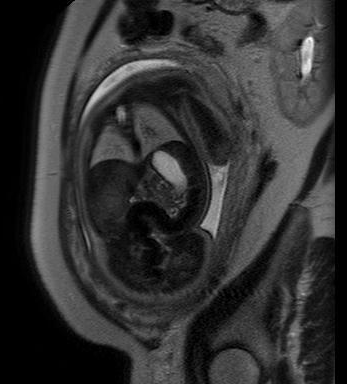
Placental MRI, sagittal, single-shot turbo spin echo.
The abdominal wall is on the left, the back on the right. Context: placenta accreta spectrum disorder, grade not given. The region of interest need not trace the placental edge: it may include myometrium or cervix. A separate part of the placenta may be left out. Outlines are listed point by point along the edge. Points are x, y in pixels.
The placenta accreta region of interest is at most about 10% as thick as it is long.
Placenta accreta region of interest: outline 186,43 193,43 220,59 236,76 259,131 251,197 224,269 208,290 219,221 237,147 238,122 216,84 198,69 179,60 177,53.